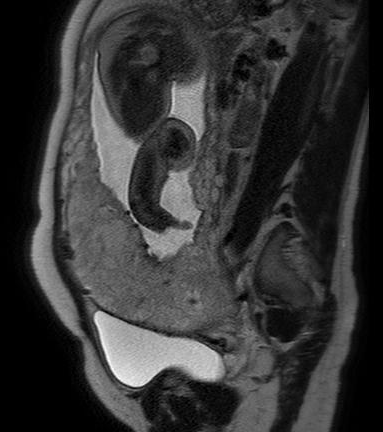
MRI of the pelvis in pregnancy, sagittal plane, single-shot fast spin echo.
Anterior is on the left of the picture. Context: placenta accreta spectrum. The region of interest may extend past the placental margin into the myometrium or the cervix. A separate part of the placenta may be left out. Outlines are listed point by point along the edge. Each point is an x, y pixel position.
From top to bottom the placenta accreta region of interest covers roughly 45% of the picture. It fills about 10% of the picture.
Placenta accreta region of interest: outline 89,138 99,158 101,182 140,229 149,259 164,264 176,250 188,250 210,210 238,305 225,324 181,335 132,325 97,304 68,271 60,208 63,165.